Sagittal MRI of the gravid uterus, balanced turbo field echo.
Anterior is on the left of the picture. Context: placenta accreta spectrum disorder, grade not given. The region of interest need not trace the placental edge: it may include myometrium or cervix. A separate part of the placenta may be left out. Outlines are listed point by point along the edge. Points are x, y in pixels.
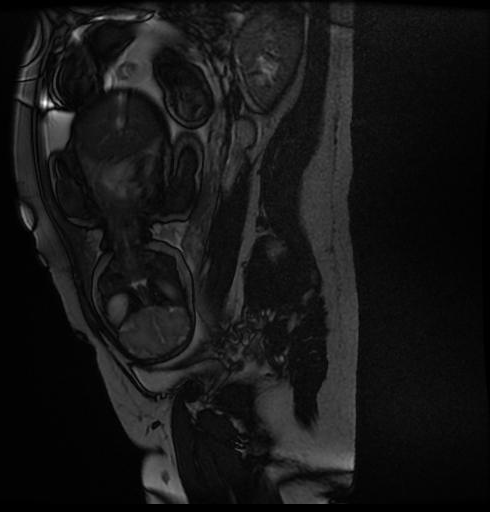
Position of the placenta accreta region of interest: outline (225, 109) (231, 119) (226, 157) (197, 280) (182, 244) (203, 195) (214, 122).
- The region takes up about 1% of the picture's area.
- From top to bottom the region covers roughly 35% of the picture.